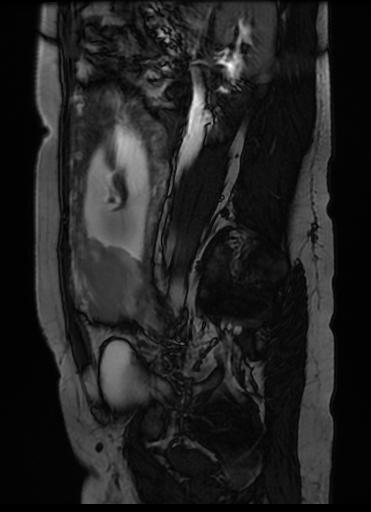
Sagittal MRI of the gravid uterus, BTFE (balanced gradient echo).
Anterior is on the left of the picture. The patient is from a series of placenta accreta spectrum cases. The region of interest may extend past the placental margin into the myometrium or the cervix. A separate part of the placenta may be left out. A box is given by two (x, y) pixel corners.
Placental region of interest: box (77, 237)-(150, 334).
The region spans about 20% of the picture's height. At its thickest the region measures about 55% of its long extent.